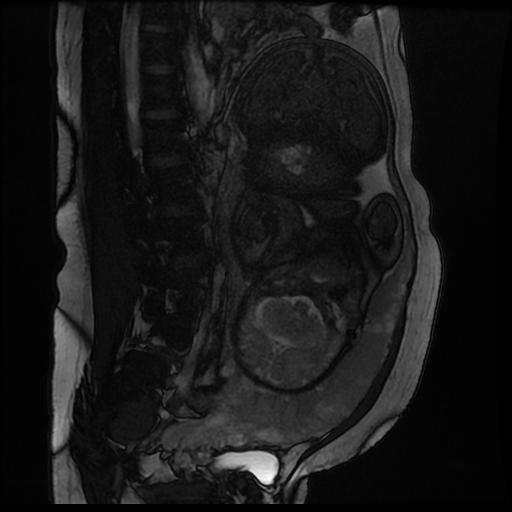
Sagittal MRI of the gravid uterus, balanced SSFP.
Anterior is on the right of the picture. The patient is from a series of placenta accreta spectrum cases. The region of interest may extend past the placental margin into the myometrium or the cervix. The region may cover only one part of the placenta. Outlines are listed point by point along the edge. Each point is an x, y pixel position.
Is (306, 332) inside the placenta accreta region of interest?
No, it lies outside the region.
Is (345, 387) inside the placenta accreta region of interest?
Yes, it lies within the region.
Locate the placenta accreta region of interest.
Placenta accreta region of interest: outline (409, 246) (377, 287) (356, 346) (321, 384) (288, 395) (258, 391) (226, 349) (212, 415) (219, 434) (241, 442) (295, 443) (335, 427) (362, 400) (387, 353) (414, 263).